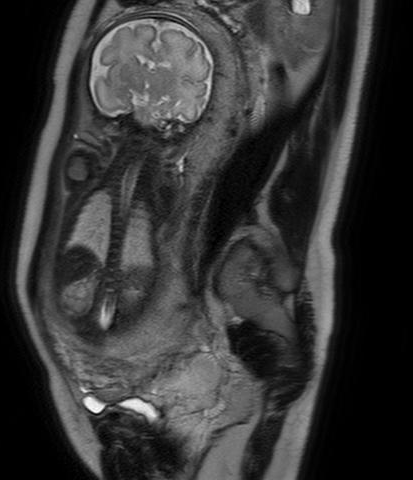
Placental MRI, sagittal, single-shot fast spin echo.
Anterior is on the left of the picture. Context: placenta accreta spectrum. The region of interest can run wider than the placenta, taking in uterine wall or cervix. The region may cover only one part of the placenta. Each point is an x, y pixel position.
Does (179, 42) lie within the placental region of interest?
No, it lies outside the region.
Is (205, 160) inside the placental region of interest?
Yes, it lies within the region.
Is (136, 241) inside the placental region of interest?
No, it is outside.